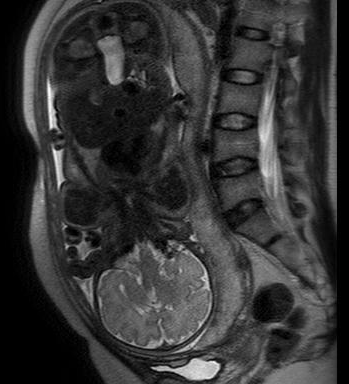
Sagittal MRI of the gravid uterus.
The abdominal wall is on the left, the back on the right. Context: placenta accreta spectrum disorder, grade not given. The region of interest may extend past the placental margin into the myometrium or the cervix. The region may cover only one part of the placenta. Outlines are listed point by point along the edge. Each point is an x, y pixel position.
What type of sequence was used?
Single-shot fast spin echo.
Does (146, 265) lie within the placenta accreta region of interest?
No.
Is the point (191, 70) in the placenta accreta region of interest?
Yes.
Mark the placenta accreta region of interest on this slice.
Placenta accreta region of interest: outline (168, 8) (176, 8) (199, 31) (208, 63) (196, 154) (215, 219) (240, 244) (247, 258) (253, 281) (244, 311) (244, 324) (258, 329) (263, 338) (264, 351) (258, 367) (230, 364) (219, 355) (191, 352) (213, 321) (217, 294) (214, 271) (193, 218) (198, 194) (184, 147) (192, 103) (174, 73) (171, 28) (163, 11).